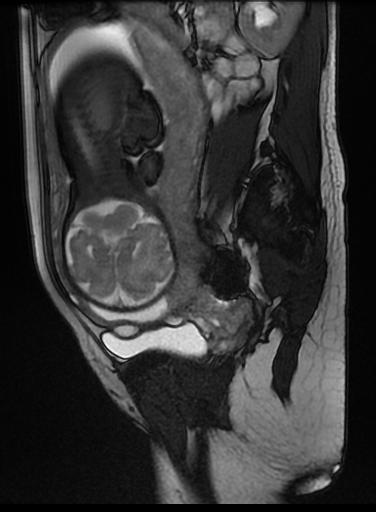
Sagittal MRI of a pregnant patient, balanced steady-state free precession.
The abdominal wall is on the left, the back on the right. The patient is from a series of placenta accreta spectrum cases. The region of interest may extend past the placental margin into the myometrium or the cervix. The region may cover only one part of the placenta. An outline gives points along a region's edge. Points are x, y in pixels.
Placenta accreta region of interest: outline (150, 19) (198, 72) (209, 106) (196, 192) (198, 229) (209, 247) (202, 278) (205, 296) (190, 311) (178, 314) (174, 314) (170, 300) (177, 288) (181, 260) (157, 198) (166, 172) (164, 111) (131, 38).
The region fills about 6% of the picture.